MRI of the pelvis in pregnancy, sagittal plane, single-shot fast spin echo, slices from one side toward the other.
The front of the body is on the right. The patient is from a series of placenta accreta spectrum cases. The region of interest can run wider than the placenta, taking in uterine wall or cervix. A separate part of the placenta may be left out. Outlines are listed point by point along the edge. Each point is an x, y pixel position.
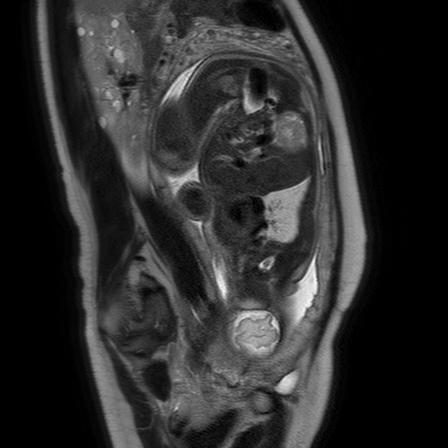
Image 1: placental region of interest, outline (321, 119) (326, 174) (322, 186) (322, 247) (318, 264) (318, 287) (302, 322) (282, 350) (264, 362) (228, 355) (238, 374) (254, 374) (305, 346) (325, 304) (337, 249) (326, 129).
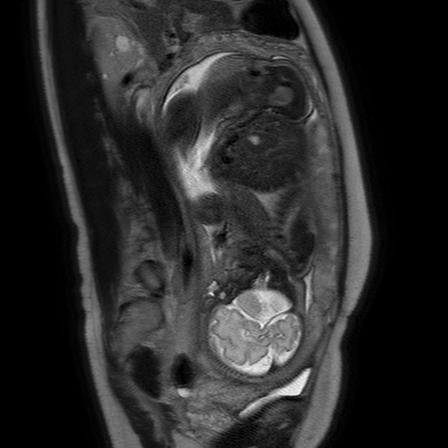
Image 2: region of interest, outline (327, 116) (319, 117) (312, 136) (312, 176) (325, 230) (316, 297) (309, 312) (311, 325) (304, 350) (286, 371) (268, 381) (231, 382) (221, 373) (206, 369) (191, 399) (196, 412) (236, 411) (243, 403) (287, 383) (312, 358) (319, 343) (339, 281) (341, 204) (334, 164) (334, 133).
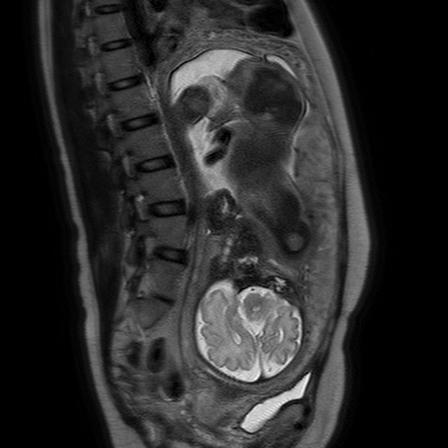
Image 3: region of interest, outline (314, 101) (297, 153) (300, 185) (319, 221) (303, 285) (307, 326) (300, 358) (279, 380) (251, 391) (224, 386) (208, 373) (194, 376) (190, 400) (198, 420) (217, 422) (251, 394) (294, 380) (316, 354) (334, 302) (340, 237) (336, 142).
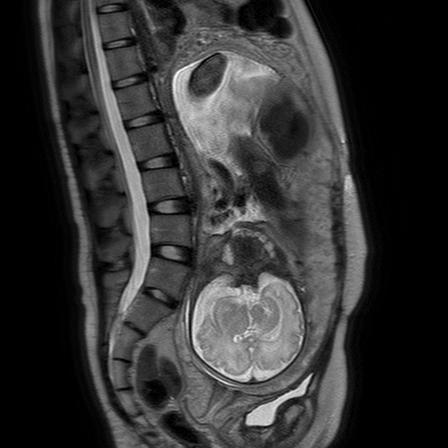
Image 4: region of interest, outline (316, 110) (315, 146) (312, 150) (305, 185) (310, 278) (308, 341) (283, 377) (261, 386) (238, 386) (218, 382) (184, 361) (186, 364) (184, 403) (205, 424) (232, 414) (296, 382) (321, 345) (340, 283) (340, 260) (337, 174) (333, 144).
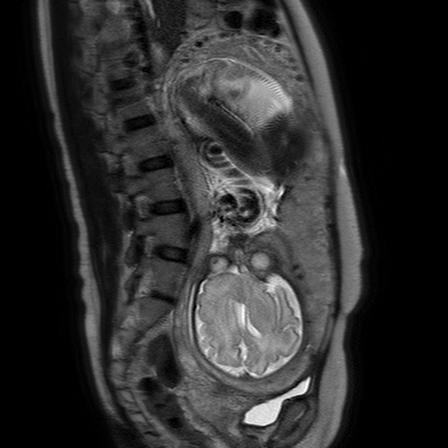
Image 5: region of interest, outline (319, 124) (305, 171) (287, 193) (279, 226) (310, 296) (310, 337) (297, 359) (276, 372) (249, 380) (224, 376) (189, 355) (184, 362) (190, 390) (197, 410) (202, 413) (225, 411) (252, 397) (269, 397) (293, 385) (308, 368) (322, 338) (332, 304) (336, 268) (327, 204) (329, 157).
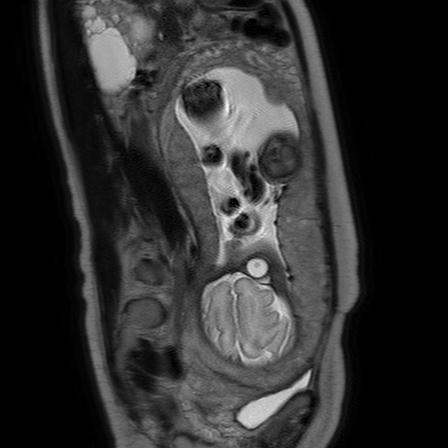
Image 6: region of interest, outline (287, 80) (300, 112) (302, 164) (287, 184) (280, 203) (280, 236) (289, 264) (296, 313) (295, 347) (282, 364) (259, 370) (230, 366) (204, 343) (194, 310) (199, 285) (215, 249) (209, 203) (200, 166) (168, 110) (163, 126) (164, 155) (196, 224) (197, 250) (185, 320) (187, 376) (209, 399) (241, 402) (291, 384) (311, 361) (322, 334) (328, 303) (327, 255) (315, 146) (305, 98).
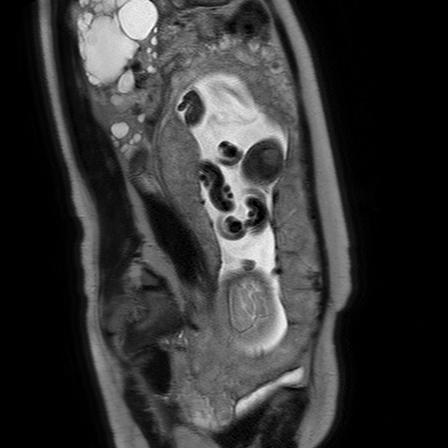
Image 7: region of interest, outline (296, 130) (289, 136) (288, 159) (275, 203) (288, 318) (284, 337) (274, 351) (262, 357) (241, 359) (204, 328) (192, 341) (194, 382) (187, 392) (177, 395) (182, 411) (194, 424) (211, 426) (229, 412) (240, 394) (248, 395) (287, 371) (301, 353) (312, 328) (320, 301) (322, 268) (304, 186) (304, 151).
The region is largest on image 6.